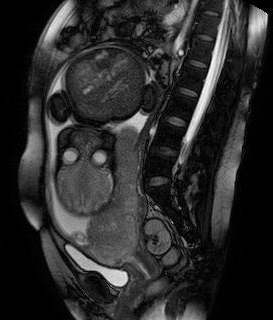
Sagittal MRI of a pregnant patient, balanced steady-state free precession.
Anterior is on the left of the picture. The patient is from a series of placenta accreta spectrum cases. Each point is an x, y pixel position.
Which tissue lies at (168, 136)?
Maternal vertebral body.
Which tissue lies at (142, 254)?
Cervix.
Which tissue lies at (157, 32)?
Maternal bowel.
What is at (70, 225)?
Amniotic fluid.
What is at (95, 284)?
Pubic bone.